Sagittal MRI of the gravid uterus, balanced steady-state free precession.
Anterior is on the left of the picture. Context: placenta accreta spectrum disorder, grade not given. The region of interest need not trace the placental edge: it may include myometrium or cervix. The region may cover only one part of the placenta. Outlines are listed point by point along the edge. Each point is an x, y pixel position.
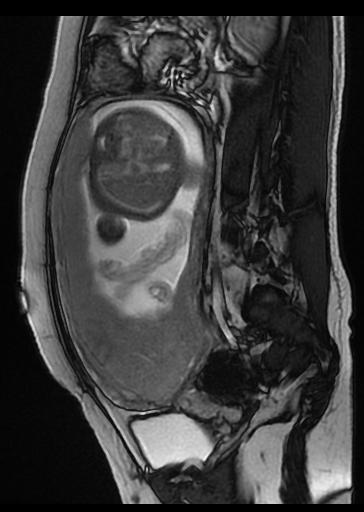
The placental region of interest spans about 60% of the picture's height. It fills about 10% of the picture.
{"placental region of interest": "outline 89,113 80,176 87,254 100,296 119,316 154,320 167,313 200,206 198,272 208,336 171,406 125,410 110,402 77,353 65,320 51,240 52,181 73,124"}